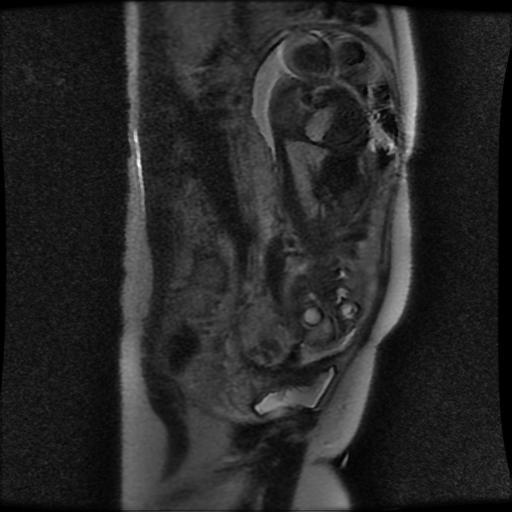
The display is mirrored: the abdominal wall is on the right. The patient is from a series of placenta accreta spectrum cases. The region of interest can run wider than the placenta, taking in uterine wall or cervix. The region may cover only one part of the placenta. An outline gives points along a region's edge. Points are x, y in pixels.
MRI of the pelvis in pregnancy, sagittal plane, single-shot TSE.
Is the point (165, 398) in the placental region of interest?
No, it is outside.
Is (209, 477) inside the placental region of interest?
No, it is outside.
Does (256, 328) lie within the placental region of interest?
Yes.
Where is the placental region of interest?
Placental region of interest: outline 244,113 226,122 247,241 247,275 224,338 226,368 220,381 224,404 237,410 266,388 296,346 278,314 277,303 265,288 264,256 276,225 277,183 271,157.